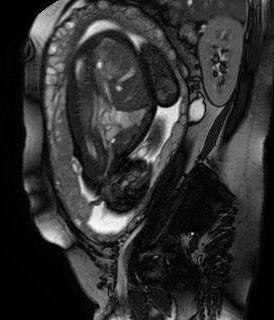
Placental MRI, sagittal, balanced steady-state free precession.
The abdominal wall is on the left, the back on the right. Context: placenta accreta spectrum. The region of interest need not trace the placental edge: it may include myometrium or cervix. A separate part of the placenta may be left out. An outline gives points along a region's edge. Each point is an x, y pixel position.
The placenta accreta region of interest takes up about 3% of the picture's area.
Placenta accreta region of interest: outline (59, 103) (64, 107) (75, 182) (87, 202) (88, 214) (83, 222) (106, 236) (116, 234) (122, 229) (119, 238) (108, 242) (93, 241) (77, 228) (62, 203) (53, 171) (50, 139) (53, 111).